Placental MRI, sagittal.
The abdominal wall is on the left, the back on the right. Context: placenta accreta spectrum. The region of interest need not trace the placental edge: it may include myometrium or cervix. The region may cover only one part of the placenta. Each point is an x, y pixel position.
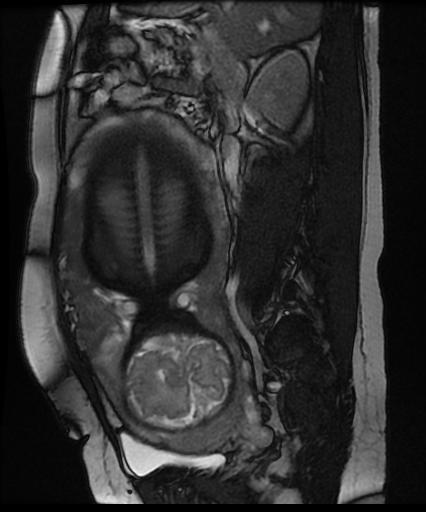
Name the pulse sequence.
BTFE (balanced gradient echo).
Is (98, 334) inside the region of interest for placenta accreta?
Yes, it is inside.
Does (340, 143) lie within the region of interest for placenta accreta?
No, it lies outside the region.